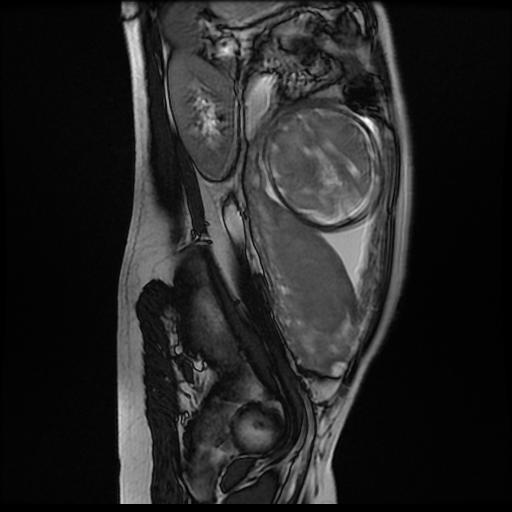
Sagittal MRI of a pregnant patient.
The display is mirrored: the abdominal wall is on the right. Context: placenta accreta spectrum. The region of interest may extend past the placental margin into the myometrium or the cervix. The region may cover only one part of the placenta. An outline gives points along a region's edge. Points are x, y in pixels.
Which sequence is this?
Balanced SSFP.
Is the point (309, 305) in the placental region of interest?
Yes.
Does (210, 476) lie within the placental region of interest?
No.
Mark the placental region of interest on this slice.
Placental region of interest: outline 242,184 276,324 300,368 331,378 361,343 343,268 309,227.